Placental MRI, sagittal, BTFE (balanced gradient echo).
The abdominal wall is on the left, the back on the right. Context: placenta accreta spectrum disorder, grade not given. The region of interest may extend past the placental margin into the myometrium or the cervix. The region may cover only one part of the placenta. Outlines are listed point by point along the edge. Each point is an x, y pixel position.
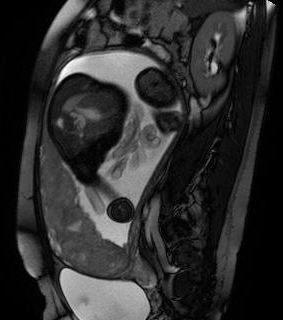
Region of interest for placenta accreta: outline 43,136 75,188 75,207 85,213 101,239 128,248 132,265 126,273 114,277 85,275 55,254 47,238 39,190 38,154.
From top to bottom the region covers roughly 45% of the picture.